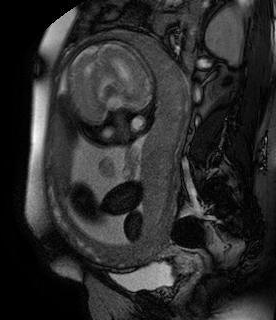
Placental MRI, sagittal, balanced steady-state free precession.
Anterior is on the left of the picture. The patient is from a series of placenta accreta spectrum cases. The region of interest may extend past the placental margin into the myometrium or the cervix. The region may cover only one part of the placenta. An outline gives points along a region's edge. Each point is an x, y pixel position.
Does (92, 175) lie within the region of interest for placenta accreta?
No, it is outside.
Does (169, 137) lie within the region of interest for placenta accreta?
Yes, it lies within the region.
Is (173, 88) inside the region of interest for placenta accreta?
Yes.
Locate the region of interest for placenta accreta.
Region of interest for placenta accreta: outline (120, 29) (140, 32) (161, 43) (187, 81) (189, 118) (181, 154) (179, 207) (170, 240) (147, 263) (109, 268) (84, 256) (59, 230) (48, 199) (46, 151) (53, 110) (68, 151) (63, 207) (87, 236) (103, 244) (140, 242) (144, 229) (142, 151) (157, 119) (159, 92) (156, 72) (145, 55) (126, 39) (113, 36).